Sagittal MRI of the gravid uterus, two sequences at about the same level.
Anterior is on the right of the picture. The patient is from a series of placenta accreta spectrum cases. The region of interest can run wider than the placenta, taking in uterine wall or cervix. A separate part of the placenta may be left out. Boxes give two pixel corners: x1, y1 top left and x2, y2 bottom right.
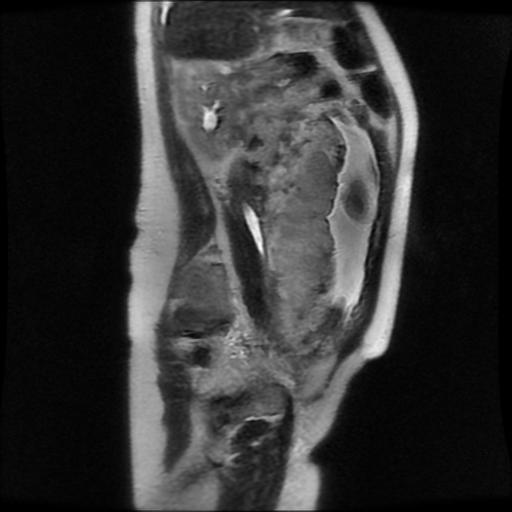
Image 1, single-shot TSE: placenta accreta region of interest, box x1=262 y1=100 x2=344 y2=354.
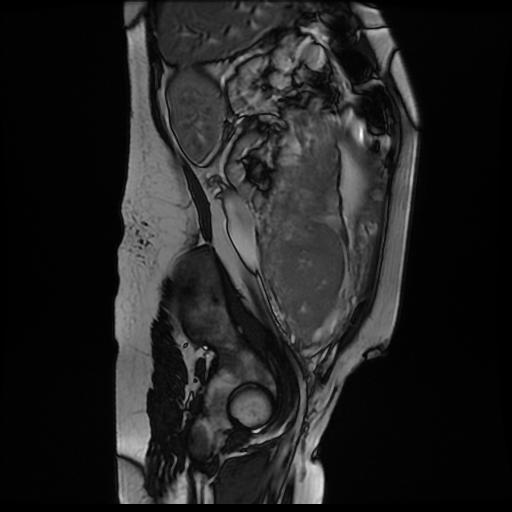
Image 2, balanced turbo field echo: region of interest, box x1=256 y1=113 x2=351 y2=345.